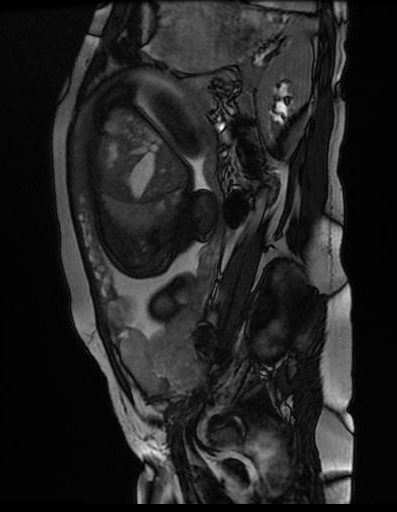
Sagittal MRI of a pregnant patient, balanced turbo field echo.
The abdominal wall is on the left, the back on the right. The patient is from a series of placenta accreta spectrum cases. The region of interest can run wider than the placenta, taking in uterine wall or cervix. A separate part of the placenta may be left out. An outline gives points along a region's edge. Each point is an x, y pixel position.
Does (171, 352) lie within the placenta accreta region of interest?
Yes, it is inside.
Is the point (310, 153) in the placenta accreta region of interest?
No, it is outside.
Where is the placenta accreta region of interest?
Placenta accreta region of interest: outline 210,244 221,245 214,289 192,334 208,361 203,369 207,381 191,392 151,397 128,374 117,351 107,312 112,285 119,296 135,299 135,314 123,325 136,329 144,338 166,328 173,315 192,302 200,254.